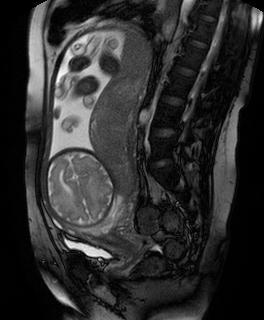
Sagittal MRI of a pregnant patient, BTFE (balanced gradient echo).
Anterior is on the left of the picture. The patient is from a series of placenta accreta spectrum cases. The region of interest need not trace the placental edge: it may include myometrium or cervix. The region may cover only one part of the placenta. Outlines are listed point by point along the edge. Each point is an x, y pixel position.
Placenta accreta region of interest: outline 129,25 146,34 151,49 150,75 137,122 140,189 133,222 135,232 150,239 136,257 124,257 87,234 107,233 119,218 123,201 109,165 93,145 90,126 101,94 120,72.
- The region spans about 70% of the picture's height.
- At its thickest the region measures about 20% of its long extent.